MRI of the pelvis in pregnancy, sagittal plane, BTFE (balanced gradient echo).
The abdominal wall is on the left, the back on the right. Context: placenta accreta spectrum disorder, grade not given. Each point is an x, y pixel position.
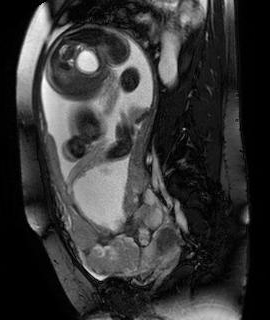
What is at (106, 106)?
Umbilical cord.
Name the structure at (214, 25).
Paraspinal muscle.
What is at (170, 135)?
Iliopsoas muscle.
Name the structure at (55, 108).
Amniotic fluid.
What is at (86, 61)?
Fetal trunk.